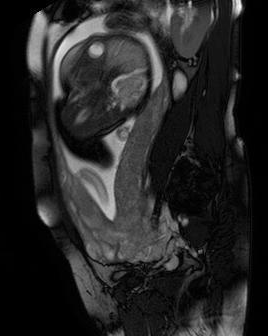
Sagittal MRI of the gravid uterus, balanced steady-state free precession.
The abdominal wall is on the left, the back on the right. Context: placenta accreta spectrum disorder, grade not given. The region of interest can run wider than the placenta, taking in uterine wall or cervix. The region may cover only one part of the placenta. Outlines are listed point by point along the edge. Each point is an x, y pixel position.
The placenta accreta region of interest takes up about 9% of the picture's area. It spans about 55% of the picture's height.
Placenta accreta region of interest: outline 166,78 168,104 149,148 144,174 152,220 151,254 100,263 90,255 65,205 57,173 56,138 67,169 112,223 119,217 116,176 124,150 146,104.